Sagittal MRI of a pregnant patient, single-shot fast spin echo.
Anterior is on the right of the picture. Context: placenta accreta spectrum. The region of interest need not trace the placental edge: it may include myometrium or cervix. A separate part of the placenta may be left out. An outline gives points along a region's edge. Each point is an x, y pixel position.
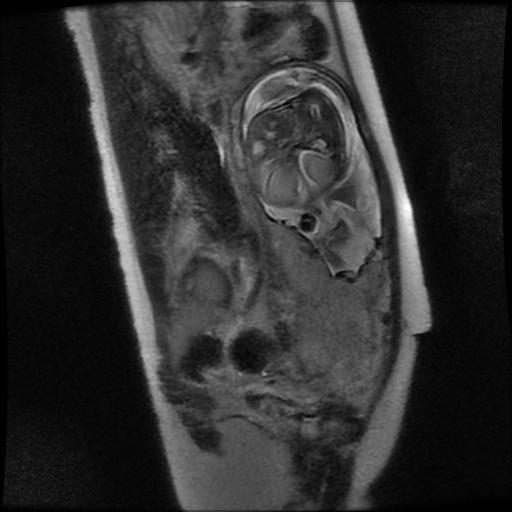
Placental region of interest: outline (260, 213) (270, 308) (283, 349) (277, 371) (331, 409) (363, 403) (389, 328) (384, 234) (362, 270) (345, 282) (331, 279) (293, 230).
From top to bottom the region covers roughly 40% of the picture. It is at most about 50% as thick as it is long.